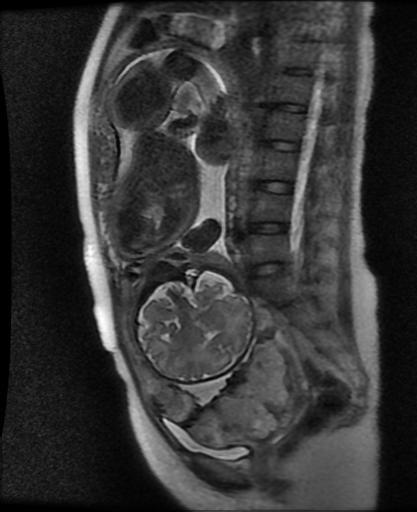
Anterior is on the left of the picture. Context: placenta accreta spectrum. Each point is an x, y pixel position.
Sagittal MRI of the gravid uterus, single-shot fast spin echo.
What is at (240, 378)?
Placenta.
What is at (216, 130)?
Fetal limb.
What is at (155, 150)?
Fetal trunk.
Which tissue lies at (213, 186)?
Amniotic fluid.
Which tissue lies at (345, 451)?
Subcutaneous fat.